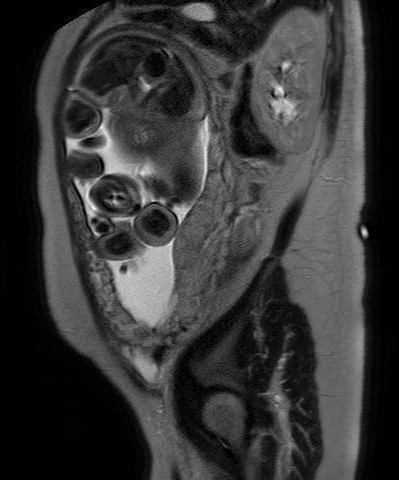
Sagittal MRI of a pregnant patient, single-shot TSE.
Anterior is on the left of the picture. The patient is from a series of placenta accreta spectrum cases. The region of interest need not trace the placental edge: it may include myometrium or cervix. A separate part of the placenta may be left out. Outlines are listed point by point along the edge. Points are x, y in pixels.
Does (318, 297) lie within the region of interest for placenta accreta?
No.
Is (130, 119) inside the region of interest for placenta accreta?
No, it is outside.
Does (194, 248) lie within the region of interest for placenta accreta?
Yes, it lies within the region.
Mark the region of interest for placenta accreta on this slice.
Region of interest for placenta accreta: outline 219,130 234,193 230,239 209,304 178,347 135,347 116,332 99,306 77,232 70,178 82,204 92,247 110,271 126,316 140,328 153,328 163,322 176,283 171,252 175,231 204,196.